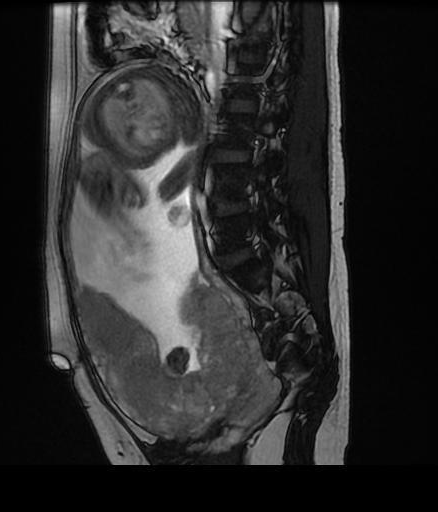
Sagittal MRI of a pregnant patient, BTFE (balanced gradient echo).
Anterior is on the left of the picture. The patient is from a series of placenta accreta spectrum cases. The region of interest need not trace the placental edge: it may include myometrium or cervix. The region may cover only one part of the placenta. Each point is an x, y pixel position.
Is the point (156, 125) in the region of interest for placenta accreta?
No.
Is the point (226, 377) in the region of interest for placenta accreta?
Yes, it lies within the region.
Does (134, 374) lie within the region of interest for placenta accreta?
Yes.